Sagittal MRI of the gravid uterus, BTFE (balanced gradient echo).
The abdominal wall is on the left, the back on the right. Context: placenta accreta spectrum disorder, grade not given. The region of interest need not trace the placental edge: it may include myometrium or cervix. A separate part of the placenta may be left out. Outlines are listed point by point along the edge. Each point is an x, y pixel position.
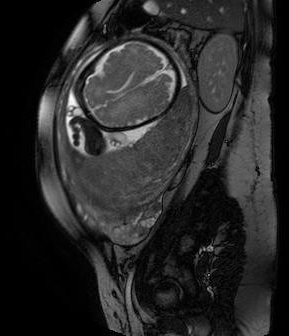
{"region of interest for placenta accreta": "outline (192, 85) (197, 109) (189, 151) (151, 204) (130, 212) (111, 210) (88, 201) (74, 189) (65, 172) (64, 146) (91, 158) (134, 145) (171, 112) (181, 92)"}
From top to bottom the region covers roughly 40% of the picture.